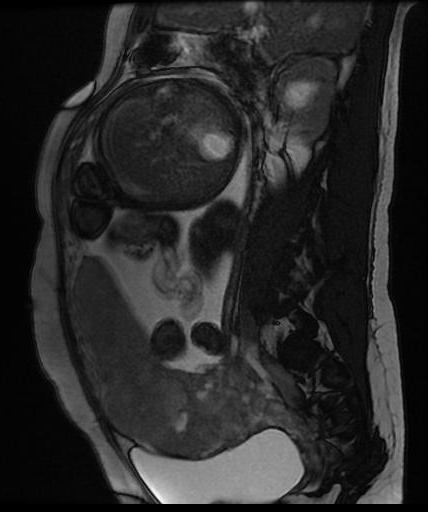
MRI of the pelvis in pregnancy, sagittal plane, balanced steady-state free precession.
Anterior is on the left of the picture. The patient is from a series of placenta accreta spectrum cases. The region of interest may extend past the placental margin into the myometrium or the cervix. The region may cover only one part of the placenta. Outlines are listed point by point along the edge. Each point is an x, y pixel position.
Measurements: At its thickest the placental region of interest measures about 30% of its long extent.
Position of the placental region of interest: outline 82,254 117,283 159,359 195,376 239,357 282,401 291,418 287,433 268,426 200,458 162,454 123,436 92,389 72,326 68,287.